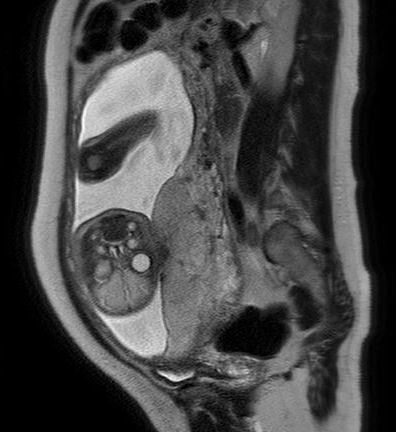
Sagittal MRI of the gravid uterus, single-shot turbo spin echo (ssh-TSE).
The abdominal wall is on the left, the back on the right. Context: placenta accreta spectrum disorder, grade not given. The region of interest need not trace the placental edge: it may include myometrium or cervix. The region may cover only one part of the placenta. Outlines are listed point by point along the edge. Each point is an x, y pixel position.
- The region of interest for placenta accreta fills about 7% of the picture.
- From top to bottom the region covers roughly 45% of the picture.
Region of interest for placenta accreta: outline 219,164 238,273 235,311 189,359 163,364 170,343 163,300 170,253 154,211 168,180.